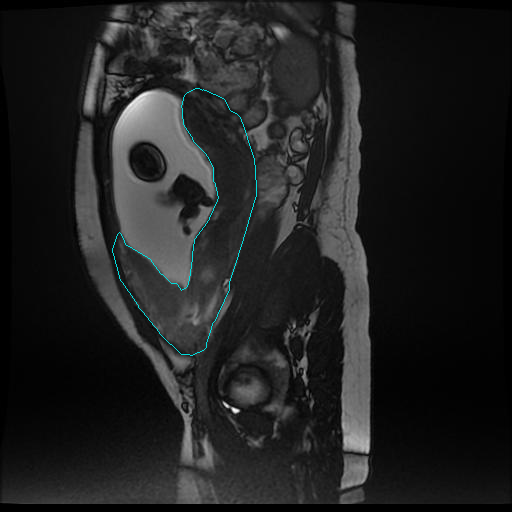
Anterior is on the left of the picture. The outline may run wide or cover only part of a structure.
MRI of the pelvis in pregnancy, sagittal plane, BTFE (balanced gradient echo), with an outline drawn in.
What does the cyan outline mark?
The region of interest for placenta accreta. It spans about 50% of the picture's height. It takes up about 5% of the picture's area.